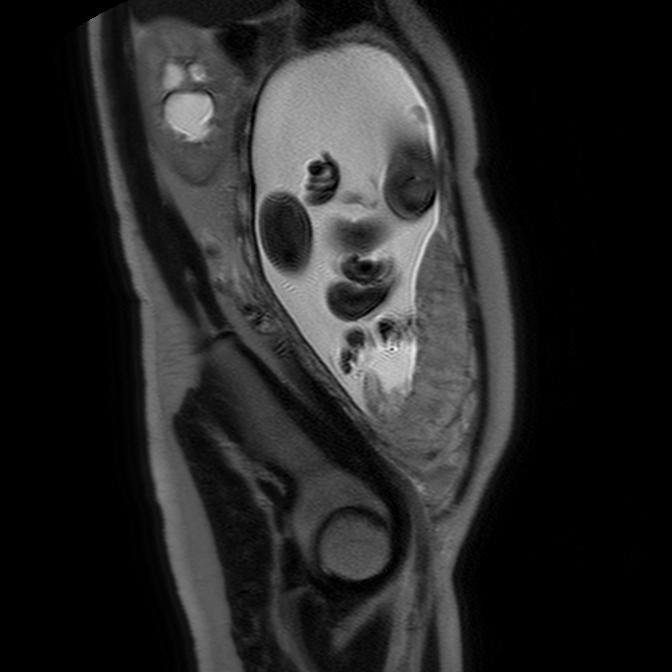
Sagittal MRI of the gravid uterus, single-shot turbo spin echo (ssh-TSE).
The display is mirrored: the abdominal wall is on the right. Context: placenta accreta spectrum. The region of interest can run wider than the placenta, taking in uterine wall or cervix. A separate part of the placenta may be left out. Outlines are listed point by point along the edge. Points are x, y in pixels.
The placenta accreta region of interest spans about 40% of the picture's height.
Placenta accreta region of interest: outline 450,209 418,281 413,378 395,397 381,397 366,367 375,431 407,463 450,459 476,404 478,347.